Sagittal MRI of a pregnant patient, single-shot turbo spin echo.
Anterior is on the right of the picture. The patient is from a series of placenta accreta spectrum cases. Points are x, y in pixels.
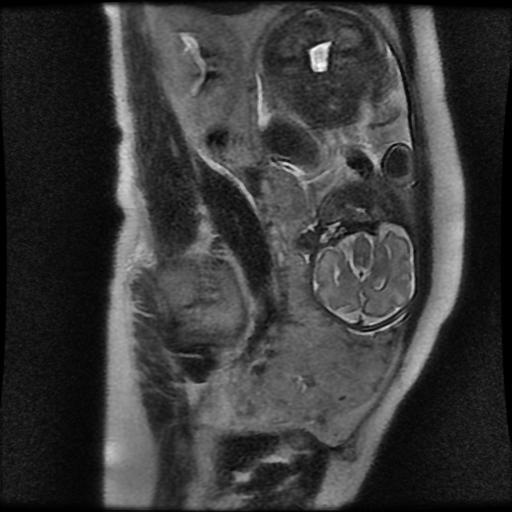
Fetal trunk: (373, 77) and (311, 104).
Paraspinal muscle: (159, 127).
Fetal face or neck: (328, 211).
Gluteal muscle: (175, 223).
Iliopsoas muscle: (238, 226).
Fetal brain: (351, 292).
Placenta: (356, 350) and (296, 408).